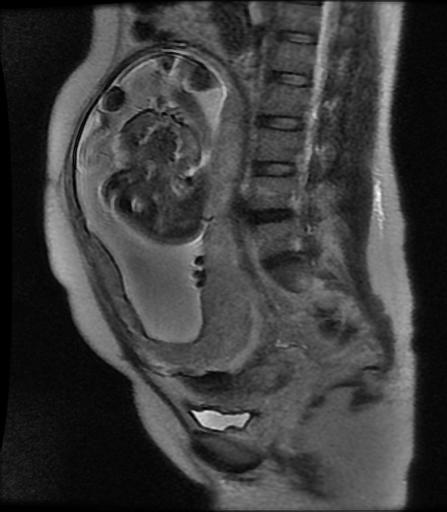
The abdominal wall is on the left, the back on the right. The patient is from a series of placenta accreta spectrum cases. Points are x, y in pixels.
Placental MRI, sagittal, single-shot turbo spin echo (ssh-TSE).
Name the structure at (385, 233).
Subcutaneous fat.
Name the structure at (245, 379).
Cervix.
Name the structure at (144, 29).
Maternal bowel.
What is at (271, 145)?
Maternal vertebral body.
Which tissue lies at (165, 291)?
Amniotic fluid.